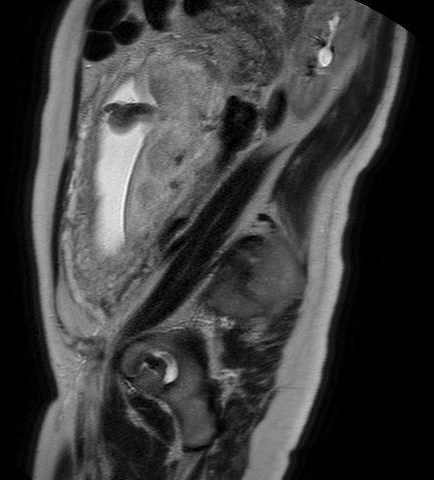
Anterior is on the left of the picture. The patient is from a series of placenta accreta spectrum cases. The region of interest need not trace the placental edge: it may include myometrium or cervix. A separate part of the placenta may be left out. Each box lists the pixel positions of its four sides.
Sagittal MRI of the gravid uterus, single-shot fast spin echo.
From top to bottom the placental region of interest covers roughly 45% of the picture. It fills about 6% of the picture.
Position of the placental region of interest: box left=125, top=44, right=223, bottom=251.